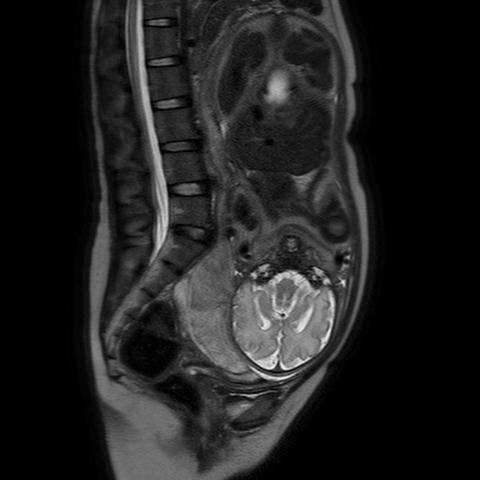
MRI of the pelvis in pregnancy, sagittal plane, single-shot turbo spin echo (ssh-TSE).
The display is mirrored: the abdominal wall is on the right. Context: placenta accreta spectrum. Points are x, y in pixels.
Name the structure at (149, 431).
Subcutaneous fat.
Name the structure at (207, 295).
Placenta.
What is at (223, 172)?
Myometrium.
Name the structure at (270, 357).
Fetal brain.
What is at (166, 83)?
Maternal vertebral body.